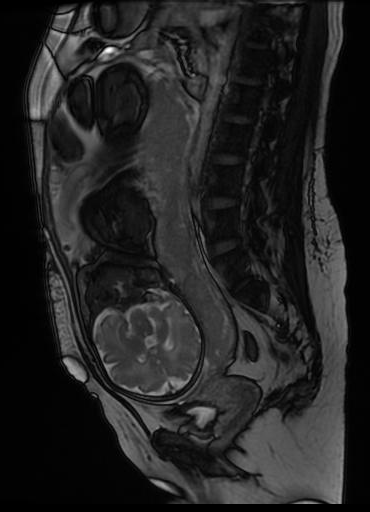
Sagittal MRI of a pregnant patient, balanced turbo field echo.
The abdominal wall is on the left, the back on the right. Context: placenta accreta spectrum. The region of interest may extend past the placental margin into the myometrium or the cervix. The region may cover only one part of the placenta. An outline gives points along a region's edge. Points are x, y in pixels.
Position of the placenta accreta region of interest: outline (162, 72) (198, 98) (190, 176) (194, 240) (214, 271) (240, 332) (226, 375) (256, 384) (261, 392) (249, 409) (236, 414) (217, 403) (180, 403) (204, 381) (204, 337) (196, 309) (154, 247) (153, 197) (141, 153) (154, 88).
- The region takes up about 7% of the picture's area.
- It spans about 65% of the picture's height.